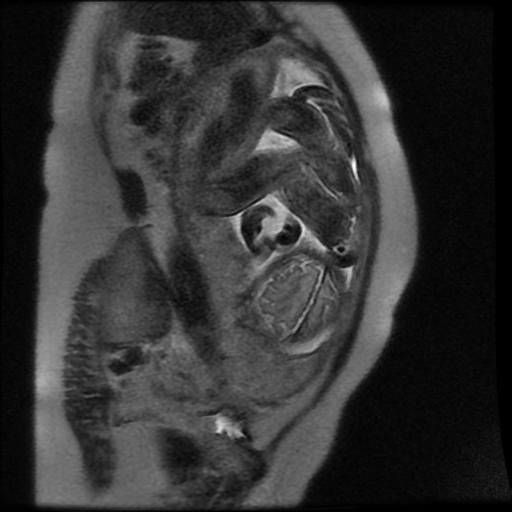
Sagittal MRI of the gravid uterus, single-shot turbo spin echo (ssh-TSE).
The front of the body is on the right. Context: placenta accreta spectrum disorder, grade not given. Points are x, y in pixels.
Maternal bowel: (161, 87).
Subcutaneous fat: (71, 245) and (62, 476).
Gluteal muscle: (84, 405).